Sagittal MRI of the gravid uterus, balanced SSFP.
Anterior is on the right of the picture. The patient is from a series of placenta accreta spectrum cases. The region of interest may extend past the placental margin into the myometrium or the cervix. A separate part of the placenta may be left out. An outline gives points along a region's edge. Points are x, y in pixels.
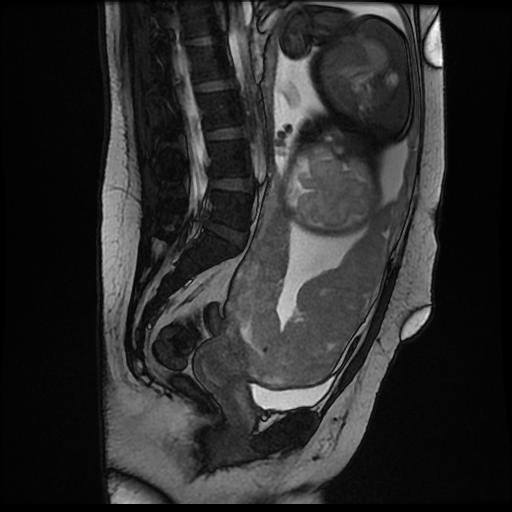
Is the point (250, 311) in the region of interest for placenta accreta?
Yes.
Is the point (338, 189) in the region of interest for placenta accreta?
No, it is outside.
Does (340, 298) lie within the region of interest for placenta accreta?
Yes, it lies within the region.
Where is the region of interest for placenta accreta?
Region of interest for placenta accreta: outline 275,171 252,241 231,283 223,324 200,345 196,357 204,378 214,385 254,381 279,389 321,381 337,363 382,283 396,203 335,269 304,283 292,319 279,330 274,312 285,274 290,222.